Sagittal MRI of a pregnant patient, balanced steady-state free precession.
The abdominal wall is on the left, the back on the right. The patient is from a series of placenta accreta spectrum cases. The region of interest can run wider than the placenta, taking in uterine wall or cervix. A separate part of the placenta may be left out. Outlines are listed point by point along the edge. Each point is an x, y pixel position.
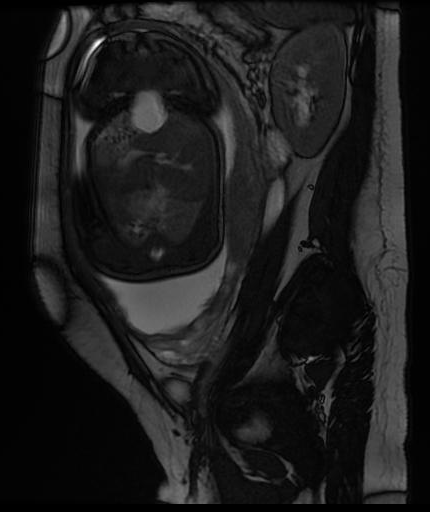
From top to bottom the region of interest for placenta accreta covers roughly 50% of the picture.
Position of the region of interest for placenta accreta: outline 240,105 255,132 266,180 262,223 234,304 214,347 201,361 178,367 151,352 140,338 170,339 194,326 216,299 228,252 228,190 235,164 234,111.